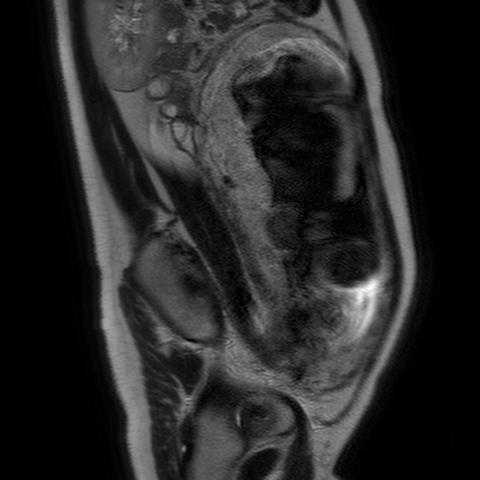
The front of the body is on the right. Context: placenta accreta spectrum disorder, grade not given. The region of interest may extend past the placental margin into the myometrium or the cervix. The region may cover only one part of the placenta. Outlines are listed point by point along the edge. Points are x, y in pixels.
Sagittal MRI of a pregnant patient, single-shot turbo spin echo.
Measurements: The placenta accreta region of interest fills about 4% of the picture. It spans about 55% of the picture's height.
Position of the placenta accreta region of interest: outline (273, 21) (254, 25) (221, 51) (204, 89) (195, 139) (244, 260) (264, 294) (280, 296) (282, 269) (263, 235) (270, 189) (243, 146) (228, 95) (235, 68) (260, 48) (306, 34) (304, 26).